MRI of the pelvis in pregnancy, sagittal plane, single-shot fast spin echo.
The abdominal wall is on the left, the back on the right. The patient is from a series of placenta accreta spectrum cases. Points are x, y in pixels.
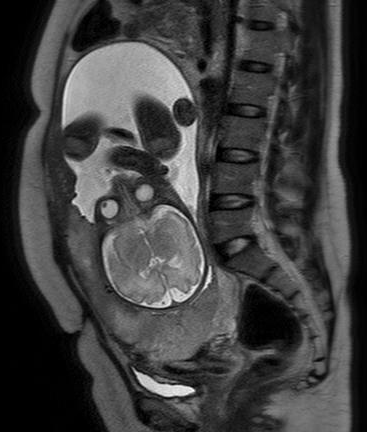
Maternal bowel: (84, 38).
Amniotic fluid: (144, 69) and (81, 87).
Fetal limb: (156, 124).
Maternal vertebral body: (242, 133).
Fetal brain: (158, 242).
Placenta: (203, 315).
Cervix: (209, 367).